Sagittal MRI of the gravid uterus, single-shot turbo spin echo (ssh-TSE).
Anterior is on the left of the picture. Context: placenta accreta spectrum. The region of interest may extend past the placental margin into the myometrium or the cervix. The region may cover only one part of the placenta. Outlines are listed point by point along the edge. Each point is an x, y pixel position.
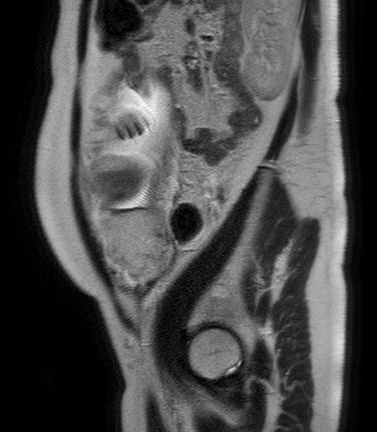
Position of the placental region of interest: outline 151,208 166,214 174,256 147,286 130,285 96,246 91,219 99,212 139,214.
The region is at most about 75% as thick as it is long.